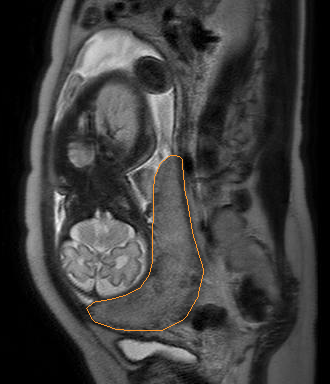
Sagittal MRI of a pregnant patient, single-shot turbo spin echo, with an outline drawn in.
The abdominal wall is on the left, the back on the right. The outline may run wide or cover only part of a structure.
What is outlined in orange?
The placental region of interest. It fills about 6% of the picture. It spans about 45% of the picture's height.